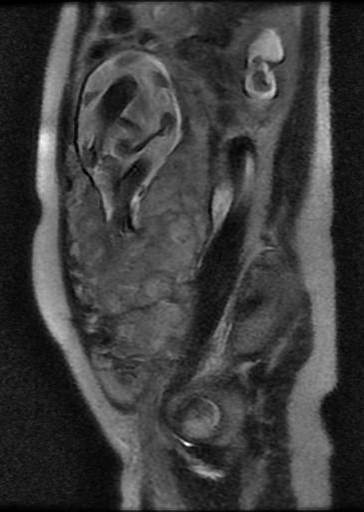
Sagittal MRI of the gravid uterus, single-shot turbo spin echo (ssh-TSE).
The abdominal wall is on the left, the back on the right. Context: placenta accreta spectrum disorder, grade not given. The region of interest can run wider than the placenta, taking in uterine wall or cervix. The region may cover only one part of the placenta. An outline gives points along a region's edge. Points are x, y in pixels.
Measurements: From top to bottom the placental region of interest covers roughly 55% of the picture.
Placental region of interest: outline 182,82 198,97 209,132 207,219 178,348 151,370 129,375 85,332 70,237 70,148 91,180 110,232 131,237 143,185 185,140 190,120.